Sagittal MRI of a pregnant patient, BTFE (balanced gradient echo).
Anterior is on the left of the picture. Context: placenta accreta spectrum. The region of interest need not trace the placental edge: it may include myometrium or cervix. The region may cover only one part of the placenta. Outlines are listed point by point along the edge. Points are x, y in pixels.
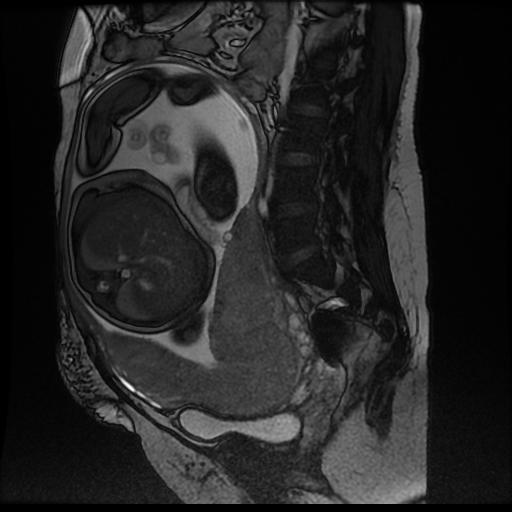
Region of interest for placenta accreta: outline 250,197 268,251 302,309 309,341 318,357 342,371 333,405 301,419 281,412 254,420 228,420 198,405 165,411 150,406 122,382 97,328 154,343 194,365 216,365 210,322 221,259.
From top to bottom the region covers roughly 45% of the picture. It fills about 9% of the picture.